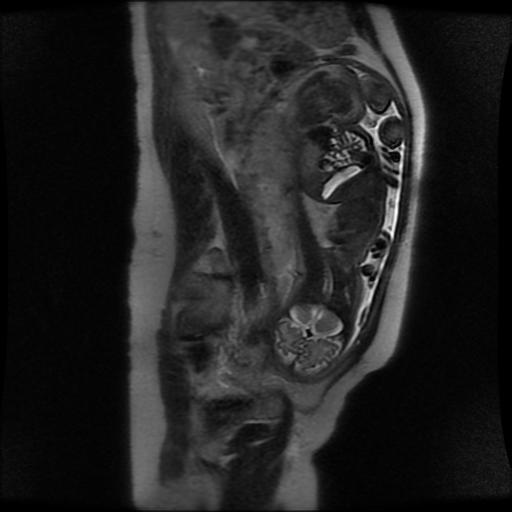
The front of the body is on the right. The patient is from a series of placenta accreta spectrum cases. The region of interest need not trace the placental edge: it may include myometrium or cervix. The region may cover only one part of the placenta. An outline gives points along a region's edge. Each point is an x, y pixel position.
Placental MRI, sagittal, single-shot turbo spin echo.
Position of the placental region of interest: outline 265,107 243,145 271,314 286,298 293,270 292,172 282,129.
The region is at most about 25% as thick as it is long. It takes up about 3% of the picture's area.